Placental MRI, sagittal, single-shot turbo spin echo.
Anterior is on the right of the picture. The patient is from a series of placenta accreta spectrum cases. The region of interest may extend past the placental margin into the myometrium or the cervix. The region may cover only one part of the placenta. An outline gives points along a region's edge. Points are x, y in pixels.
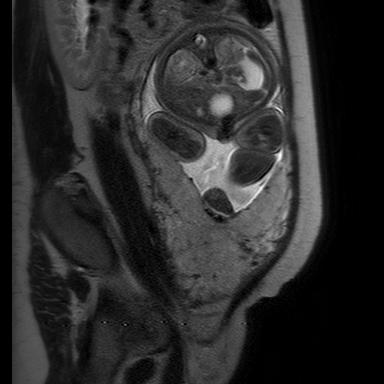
- The placental region of interest fills about 8% of the picture.
- From top to bottom the region covers roughly 45% of the picture.
Placental region of interest: outline (135, 124) (156, 195) (155, 214) (183, 297) (197, 305) (223, 299) (284, 240) (291, 197) (284, 161) (245, 211) (218, 221) (210, 218) (176, 163).